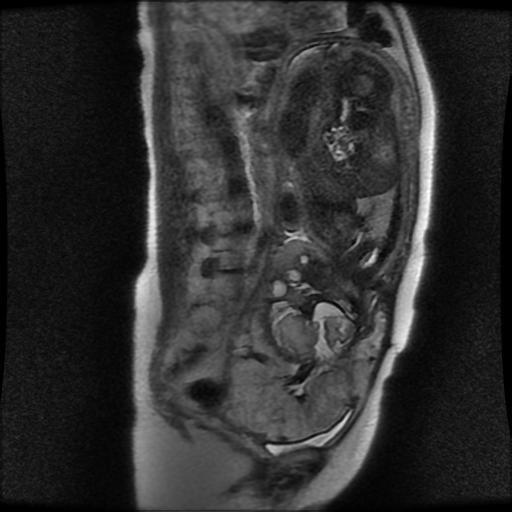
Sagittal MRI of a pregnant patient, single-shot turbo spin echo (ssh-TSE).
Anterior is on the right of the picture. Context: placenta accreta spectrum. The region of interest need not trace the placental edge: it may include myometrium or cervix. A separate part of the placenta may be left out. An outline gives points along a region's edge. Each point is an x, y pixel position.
The placenta accreta region of interest fills about 5% of the picture. From top to bottom the region covers roughly 30% of the picture.
Position of the placenta accreta region of interest: outline (388, 294) (374, 310) (373, 322) (339, 362) (309, 381) (296, 396) (288, 392) (285, 382) (290, 369) (268, 351) (259, 302) (252, 298) (236, 318) (227, 350) (226, 420) (230, 428) (255, 442) (285, 445) (327, 432) (354, 404) (379, 359).